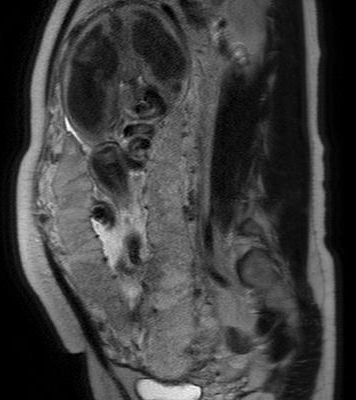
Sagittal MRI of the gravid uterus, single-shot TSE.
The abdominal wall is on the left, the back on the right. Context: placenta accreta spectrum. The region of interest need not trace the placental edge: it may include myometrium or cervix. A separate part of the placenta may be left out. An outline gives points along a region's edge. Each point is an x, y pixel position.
{"region of interest for placenta accreta": "outline 189,105 202,155 199,255 215,332 205,364 175,384 110,360 42,229 37,172 54,142 65,132 74,138 91,187 94,239 115,291 137,319 151,246 144,180 161,134 176,112"}
The region takes up about 18% of the picture's area.